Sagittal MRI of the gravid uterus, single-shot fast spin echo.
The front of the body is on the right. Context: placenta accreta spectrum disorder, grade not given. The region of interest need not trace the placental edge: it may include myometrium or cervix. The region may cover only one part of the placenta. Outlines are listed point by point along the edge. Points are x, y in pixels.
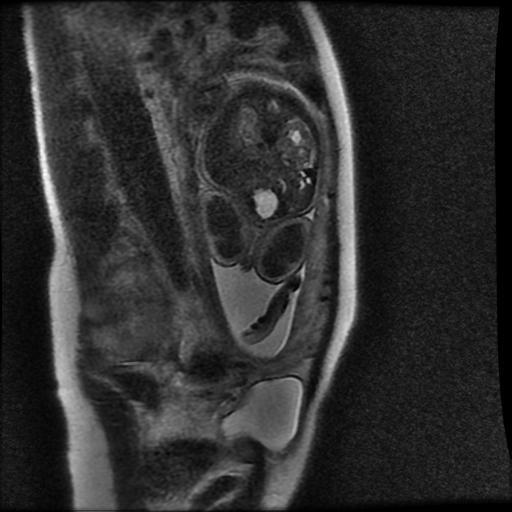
Placenta accreta region of interest: outline 320,112 326,162 291,336 272,358 260,362 235,356 241,383 274,376 319,348 335,294 328,245 334,148 331,123.
Measurements: The region spans about 55% of the picture's height. It takes up about 2% of the picture's area.